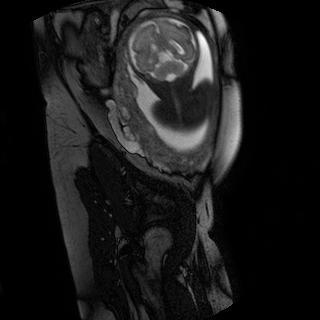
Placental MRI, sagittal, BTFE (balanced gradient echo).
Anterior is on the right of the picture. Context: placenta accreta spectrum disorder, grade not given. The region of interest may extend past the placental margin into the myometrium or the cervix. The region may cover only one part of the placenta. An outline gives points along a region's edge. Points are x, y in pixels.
Position of the placenta accreta region of interest: outline 117,44 112,79 113,98 117,112 133,134 141,154 149,165 166,173 179,174 189,179 194,173 203,170 208,161 212,150 214,121 208,137 201,147 191,152 178,152 169,148 156,136 149,123 137,109 134,102 134,86 127,78 123,54.
Measurements: From top to bottom the region covers roughly 40% of the picture. It fills about 4% of the picture.